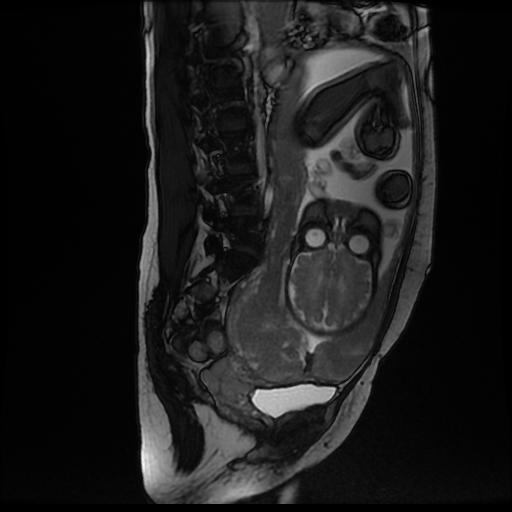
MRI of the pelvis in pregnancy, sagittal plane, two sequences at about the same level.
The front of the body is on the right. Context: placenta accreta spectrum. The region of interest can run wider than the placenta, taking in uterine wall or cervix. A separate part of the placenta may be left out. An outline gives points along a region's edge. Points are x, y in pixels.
Image 1, balanced turbo field echo: placental region of interest, outline 299,65 279,88 274,102 268,165 275,193 267,249 259,264 232,289 227,320 229,352 199,376 221,402 236,401 245,392 262,387 345,381 374,343 386,313 392,262 364,322 314,351 304,350 305,335 277,306 281,266 292,240 306,177 299,148 288,134.
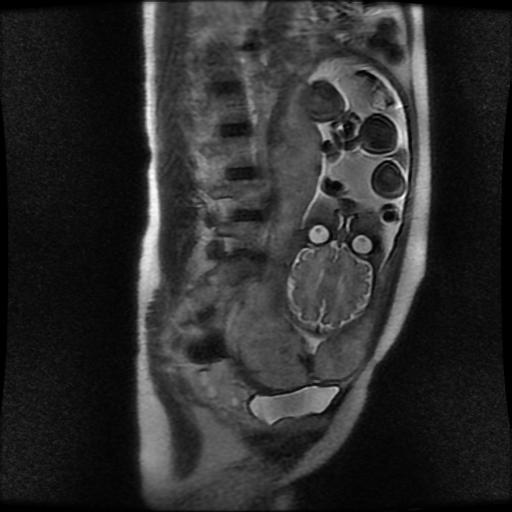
Image 2, single-shot TSE: region of interest, outline 290,75 268,123 276,200 274,217 249,277 229,314 227,355 203,369 204,379 213,393 249,396 279,391 313,378 324,381 338,378 361,358 388,284 390,254 374,309 356,328 336,341 327,342 316,356 304,351 282,320 283,259 313,193 318,149 314,128 299,109 297,90.